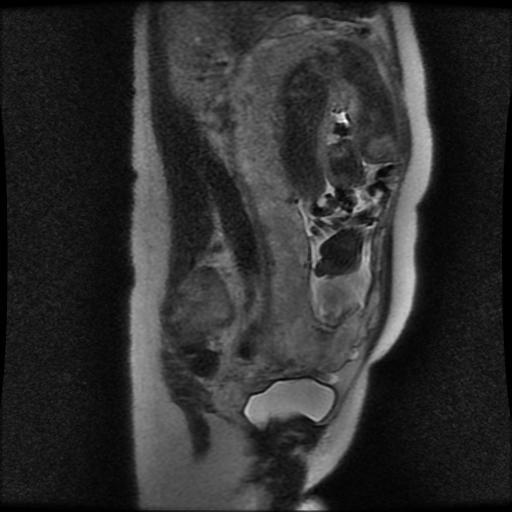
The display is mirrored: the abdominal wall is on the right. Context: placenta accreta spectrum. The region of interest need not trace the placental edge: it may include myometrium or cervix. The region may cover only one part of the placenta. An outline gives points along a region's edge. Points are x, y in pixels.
MRI of the pelvis in pregnancy, sagittal plane.
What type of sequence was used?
Single-shot turbo spin echo (ssh-TSE).
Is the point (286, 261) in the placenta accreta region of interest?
Yes, it is inside.
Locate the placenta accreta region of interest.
Placenta accreta region of interest: outline (236, 139) (239, 181) (257, 214) (266, 298) (259, 335) (265, 359) (286, 371) (332, 371) (350, 358) (359, 343) (364, 312) (354, 313) (340, 327) (318, 323) (307, 304) (305, 279) (310, 256) (296, 202).